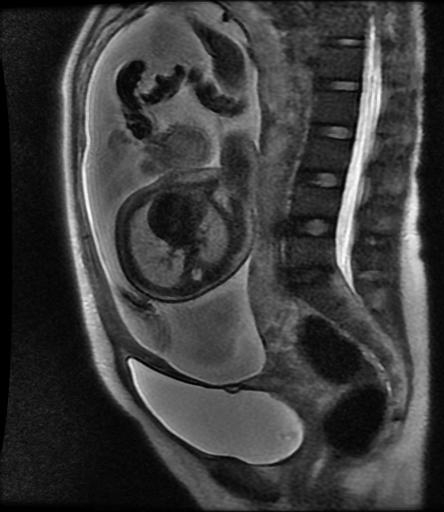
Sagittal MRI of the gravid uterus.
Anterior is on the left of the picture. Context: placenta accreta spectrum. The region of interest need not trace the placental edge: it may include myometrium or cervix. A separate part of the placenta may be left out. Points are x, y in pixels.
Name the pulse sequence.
Single-shot fast spin echo.
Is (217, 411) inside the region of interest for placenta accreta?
No.
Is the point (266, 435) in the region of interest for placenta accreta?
No, it is outside.
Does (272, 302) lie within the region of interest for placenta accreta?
Yes.